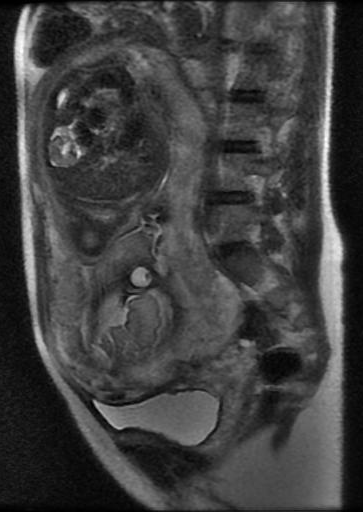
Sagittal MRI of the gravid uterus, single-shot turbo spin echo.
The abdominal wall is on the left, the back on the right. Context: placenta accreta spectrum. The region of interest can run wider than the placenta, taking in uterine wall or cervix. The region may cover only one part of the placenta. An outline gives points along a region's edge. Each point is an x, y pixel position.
Placenta accreta region of interest: outline (147, 45) (169, 54) (200, 107) (204, 154) (196, 206) (203, 249) (241, 297) (233, 335) (208, 364) (174, 380) (186, 318) (168, 247) (173, 139) (166, 103) (139, 47).
The region spans about 65% of the picture's height.